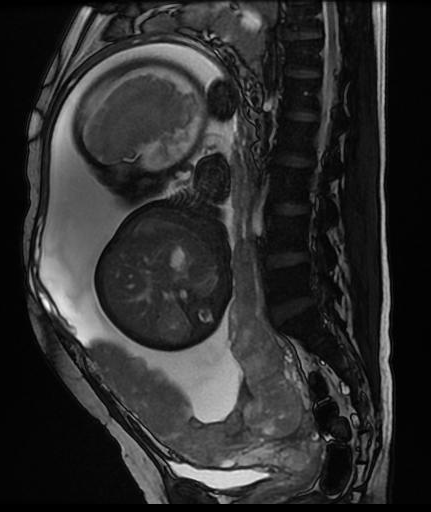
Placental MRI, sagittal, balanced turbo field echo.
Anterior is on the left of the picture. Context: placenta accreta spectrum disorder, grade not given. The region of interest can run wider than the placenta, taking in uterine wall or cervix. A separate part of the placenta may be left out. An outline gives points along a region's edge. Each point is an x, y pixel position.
Position of the placenta accreta region of interest: outline 248,231 257,244 266,320 297,355 314,404 321,455 317,468 302,476 191,466 143,427 84,347 116,343 146,370 158,368 200,423 220,424 235,411 241,384 229,309 236,292 233,255.
The region fills about 10% of the picture. It spans about 50% of the picture's height.